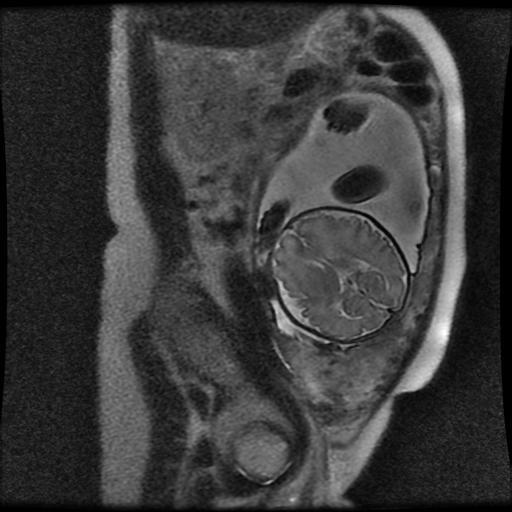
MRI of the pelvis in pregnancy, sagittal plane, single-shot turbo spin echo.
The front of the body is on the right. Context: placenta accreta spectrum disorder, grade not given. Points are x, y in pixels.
Position of the maternal bowel: (412, 91).
Position of the amniotic fluid: (302, 178).
Position of the fetal limb: (361, 183).
Position of the gluteal muscle: (173, 236) and (162, 472).
Position of the subcutaneous fat: (125, 296).
Position of the placenta: (348, 361).
Position of the iliopsoas muscle: (259, 364).